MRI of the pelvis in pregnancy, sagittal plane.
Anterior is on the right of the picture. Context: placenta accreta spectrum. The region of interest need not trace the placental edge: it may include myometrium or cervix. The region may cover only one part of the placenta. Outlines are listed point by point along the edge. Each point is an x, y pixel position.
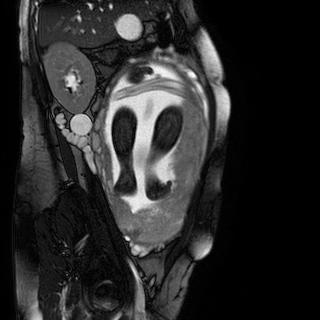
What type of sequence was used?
Balanced turbo field echo.
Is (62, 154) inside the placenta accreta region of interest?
No, it lies outside the region.
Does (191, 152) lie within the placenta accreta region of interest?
Yes.
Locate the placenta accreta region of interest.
Placenta accreta region of interest: outline (200, 96) (192, 97) (184, 103) (183, 135) (174, 161) (177, 189) (168, 200) (156, 203) (149, 211) (129, 212) (129, 206) (113, 191) (112, 171) (106, 147) (102, 144) (95, 152) (97, 169) (112, 215) (124, 237) (136, 247) (157, 247) (170, 242) (181, 232) (198, 184) (210, 129) (208, 110).